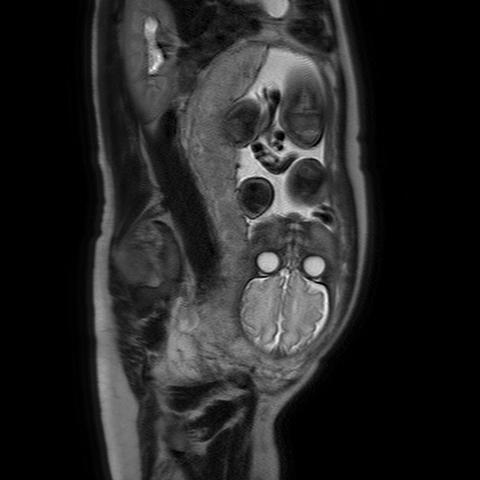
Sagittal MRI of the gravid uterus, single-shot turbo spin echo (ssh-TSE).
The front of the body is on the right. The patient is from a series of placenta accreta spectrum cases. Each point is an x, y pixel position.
Paraspinal muscle: (115, 73), (126, 121) and (132, 192).
Iliopsoas muscle: (166, 158) and (194, 230).
Placenta: (217, 177).
Fetal face or neck: (294, 242).
Fetal brain: (283, 296).
Gluteal muscle: (134, 300).